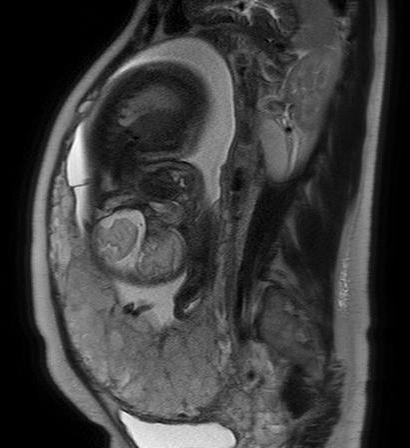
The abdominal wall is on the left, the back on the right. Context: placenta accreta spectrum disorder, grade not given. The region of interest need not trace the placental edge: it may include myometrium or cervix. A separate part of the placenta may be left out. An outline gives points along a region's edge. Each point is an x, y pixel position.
MRI of the pelvis in pregnancy, sagittal plane, single-shot turbo spin echo.
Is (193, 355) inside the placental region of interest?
Yes, it lies within the region.
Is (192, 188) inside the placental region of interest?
No, it lies outside the region.
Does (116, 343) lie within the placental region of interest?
Yes, it lies within the region.
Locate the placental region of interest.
Placental region of interest: outline 74,250 113,284 120,310 138,316 159,335 193,316 218,276 233,360 229,381 210,410 185,419 144,414 103,390 75,347 60,306 60,273.